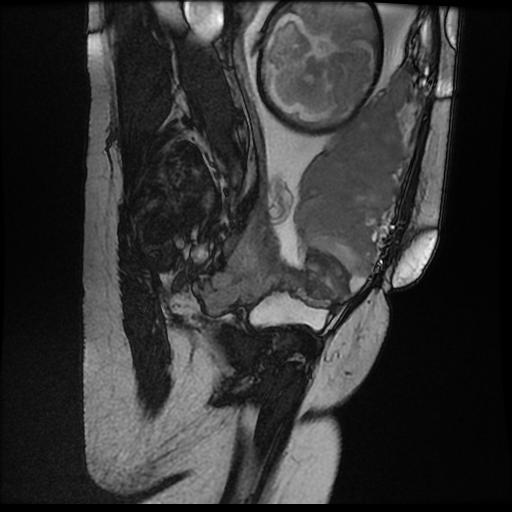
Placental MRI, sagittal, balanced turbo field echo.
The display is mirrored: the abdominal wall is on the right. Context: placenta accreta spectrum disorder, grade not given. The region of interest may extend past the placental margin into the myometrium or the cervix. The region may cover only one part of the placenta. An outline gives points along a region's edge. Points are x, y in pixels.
From top to bottom the placenta accreta region of interest covers roughly 50% of the picture. It fills about 9% of the picture.
Placenta accreta region of interest: outline 406,62 307,169 296,206 306,258 299,267 278,256 262,142 246,101 261,191 224,274 227,306 246,312 272,290 317,307 359,294 385,248 413,159 418,109.